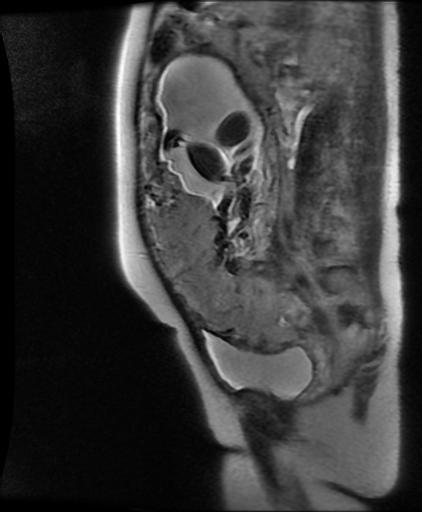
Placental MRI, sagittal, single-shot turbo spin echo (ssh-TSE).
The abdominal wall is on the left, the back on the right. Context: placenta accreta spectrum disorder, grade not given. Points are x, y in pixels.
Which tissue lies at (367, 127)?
Paraspinal muscle.
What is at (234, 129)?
Fetal limb.
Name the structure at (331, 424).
Gluteal muscle.